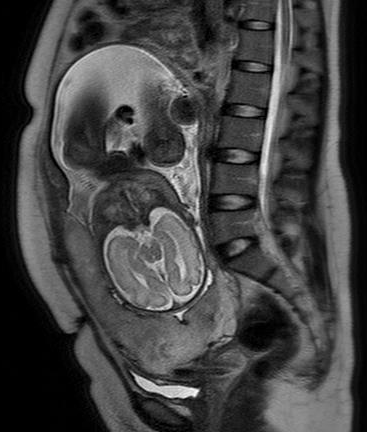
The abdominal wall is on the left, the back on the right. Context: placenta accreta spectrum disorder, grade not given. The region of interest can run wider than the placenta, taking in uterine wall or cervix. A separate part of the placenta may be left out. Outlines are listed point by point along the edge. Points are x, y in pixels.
Placental MRI, sagittal, single-shot fast spin echo.
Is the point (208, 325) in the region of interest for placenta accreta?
Yes, it is inside.
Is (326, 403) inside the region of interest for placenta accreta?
No, it lies outside the region.
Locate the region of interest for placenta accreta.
Region of interest for placenta accreta: outline (65, 207) (92, 239) (116, 303) (132, 312) (170, 314) (183, 321) (209, 290) (213, 269) (217, 265) (229, 271) (237, 280) (239, 298) (230, 340) (221, 345) (245, 352) (244, 366) (217, 382) (185, 381) (148, 374) (127, 360) (63, 257) (60, 215).